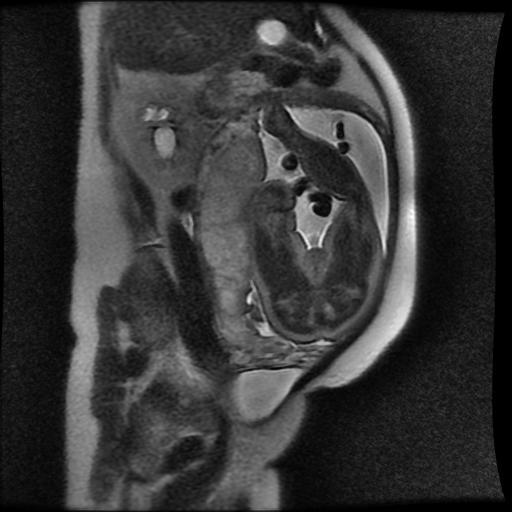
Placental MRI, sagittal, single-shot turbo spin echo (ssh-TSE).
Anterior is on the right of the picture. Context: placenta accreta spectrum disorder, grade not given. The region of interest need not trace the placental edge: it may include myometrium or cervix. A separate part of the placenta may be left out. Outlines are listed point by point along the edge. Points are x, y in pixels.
Placental region of interest: outline (240, 111) (217, 129) (202, 152) (194, 246) (216, 336) (231, 365) (295, 364) (307, 352) (282, 346) (278, 337) (258, 335) (245, 312) (243, 207) (263, 168) (263, 143) (255, 125).
The region spans about 50% of the picture's height. It takes up about 5% of the picture's area.